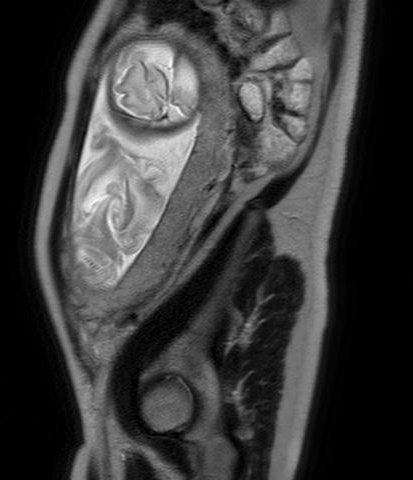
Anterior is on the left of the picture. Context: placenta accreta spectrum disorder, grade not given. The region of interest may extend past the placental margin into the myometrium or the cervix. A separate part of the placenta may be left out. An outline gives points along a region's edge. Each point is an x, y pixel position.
Sagittal MRI of the gravid uterus, single-shot turbo spin echo.
Placenta accreta region of interest: outline (186, 29) (222, 62) (233, 94) (234, 149) (226, 194) (146, 313) (107, 319) (81, 314) (67, 292) (111, 289) (122, 278) (153, 236) (192, 155) (206, 85) (199, 59) (186, 44).
From top to bottom the region covers roughly 60% of the picture.